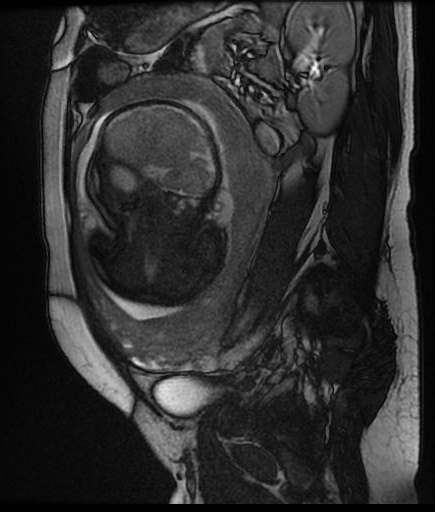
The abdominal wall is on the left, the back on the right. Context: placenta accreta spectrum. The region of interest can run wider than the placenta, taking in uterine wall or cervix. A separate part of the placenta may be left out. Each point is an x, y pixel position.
Sagittal MRI of the gravid uterus.
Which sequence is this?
Balanced turbo field echo.
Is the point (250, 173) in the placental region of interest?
Yes, it lies within the region.
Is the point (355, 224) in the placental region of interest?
No, it lies outside the region.